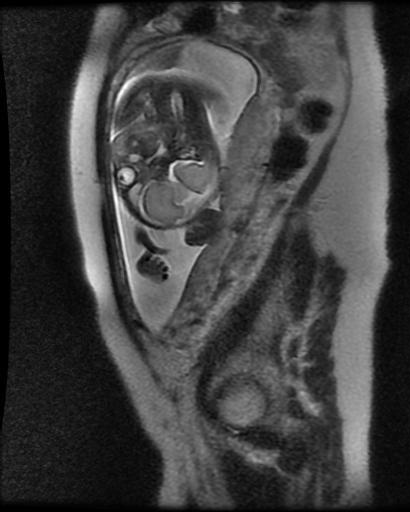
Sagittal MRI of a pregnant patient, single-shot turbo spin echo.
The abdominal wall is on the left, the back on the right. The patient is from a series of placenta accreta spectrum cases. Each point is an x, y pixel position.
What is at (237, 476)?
Hip or thigh muscle.
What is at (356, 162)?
Subcutaneous fat.
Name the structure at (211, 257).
Placenta.